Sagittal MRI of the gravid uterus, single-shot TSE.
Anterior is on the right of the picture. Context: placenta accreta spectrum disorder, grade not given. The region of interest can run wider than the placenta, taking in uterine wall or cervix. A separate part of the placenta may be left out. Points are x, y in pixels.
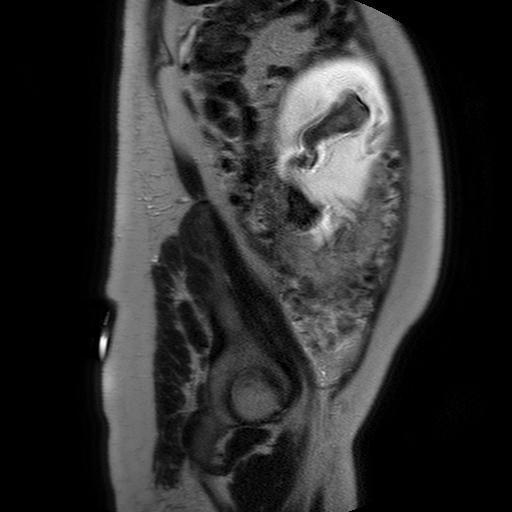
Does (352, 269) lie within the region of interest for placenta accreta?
Yes, it lies within the region.
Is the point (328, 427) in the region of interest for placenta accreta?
No, it is outside.